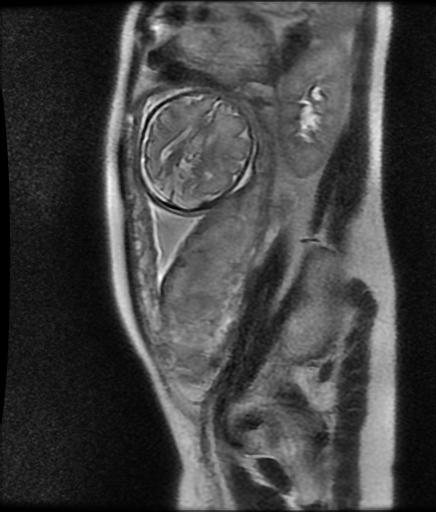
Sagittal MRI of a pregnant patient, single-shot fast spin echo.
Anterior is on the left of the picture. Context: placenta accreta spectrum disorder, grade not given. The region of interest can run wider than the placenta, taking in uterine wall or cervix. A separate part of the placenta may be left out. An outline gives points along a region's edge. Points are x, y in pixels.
- The placenta accreta region of interest spans about 40% of the picture's height.
Placenta accreta region of interest: outline 263,179 267,213 249,286 212,373 190,378 156,349 165,324 164,285 199,222.